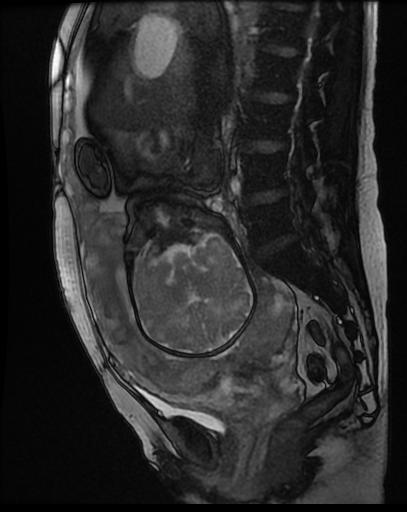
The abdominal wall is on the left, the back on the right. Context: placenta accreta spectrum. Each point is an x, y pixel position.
MRI of the pelvis in pregnancy, sagittal plane, balanced steady-state free precession.
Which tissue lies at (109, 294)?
Placenta.
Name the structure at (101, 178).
Fetal limb.
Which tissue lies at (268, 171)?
Maternal vertebral body.
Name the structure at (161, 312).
Fetal brain.
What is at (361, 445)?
Subcutaneous fat.